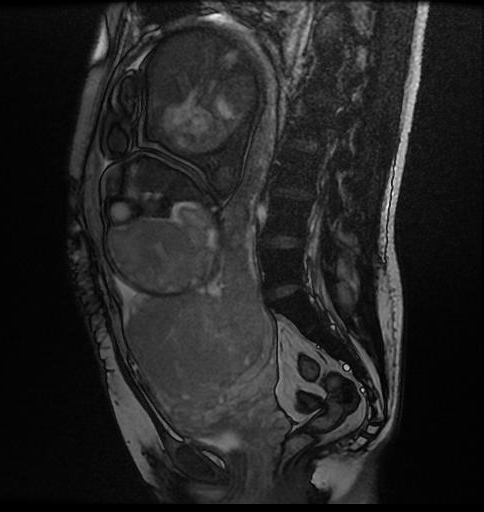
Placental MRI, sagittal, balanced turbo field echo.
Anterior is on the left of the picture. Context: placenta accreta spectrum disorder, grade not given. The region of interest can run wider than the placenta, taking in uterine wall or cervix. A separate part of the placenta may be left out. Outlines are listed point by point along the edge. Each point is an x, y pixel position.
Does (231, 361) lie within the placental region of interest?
Yes.
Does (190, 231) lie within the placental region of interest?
No, it lies outside the region.
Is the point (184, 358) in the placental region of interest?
Yes.
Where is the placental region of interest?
Placental region of interest: outline 243,204 255,206 257,274 276,332 272,390 286,416 285,428 266,442 232,428 200,437 179,430 138,382 125,338 144,300 184,292 223,295 224,220 231,206.